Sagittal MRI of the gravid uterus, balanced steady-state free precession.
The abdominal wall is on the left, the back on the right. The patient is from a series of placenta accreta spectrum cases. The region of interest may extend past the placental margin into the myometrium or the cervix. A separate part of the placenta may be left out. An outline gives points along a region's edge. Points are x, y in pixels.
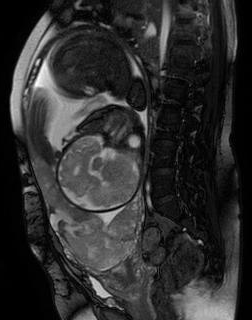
- The placental region of interest fills about 9% of the picture.
Position of the placental region of interest: outline (33, 152) (51, 170) (68, 205) (101, 219) (105, 227) (142, 190) (141, 252) (149, 271) (137, 294) (126, 298) (109, 292) (94, 275) (73, 266) (65, 257) (37, 183) (30, 154).